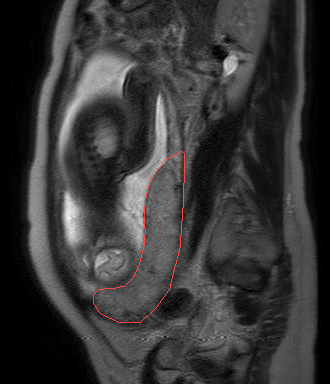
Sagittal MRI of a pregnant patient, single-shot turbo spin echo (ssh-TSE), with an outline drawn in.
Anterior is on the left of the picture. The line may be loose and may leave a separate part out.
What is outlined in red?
The placental region of interest. From top to bottom the region covers roughly 45% of the picture.